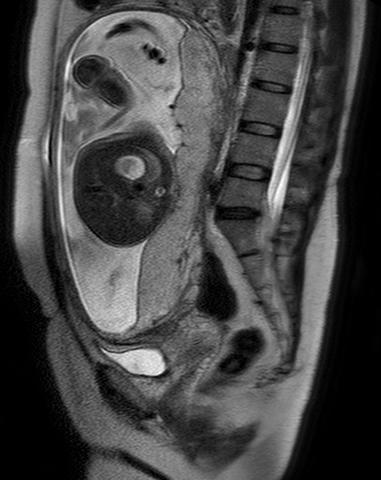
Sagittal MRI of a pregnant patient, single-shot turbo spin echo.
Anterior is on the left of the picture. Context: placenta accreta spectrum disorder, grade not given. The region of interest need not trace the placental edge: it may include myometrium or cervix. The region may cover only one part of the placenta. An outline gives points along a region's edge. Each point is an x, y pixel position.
- The region of interest for placenta accreta fills about 8% of the picture.
Position of the region of interest for placenta accreta: outline (190, 19) (213, 39) (222, 66) (225, 122) (205, 195) (194, 302) (195, 311) (212, 319) (219, 333) (212, 347) (191, 356) (124, 341) (139, 318) (142, 249) (180, 197) (174, 154) (185, 131) (175, 108).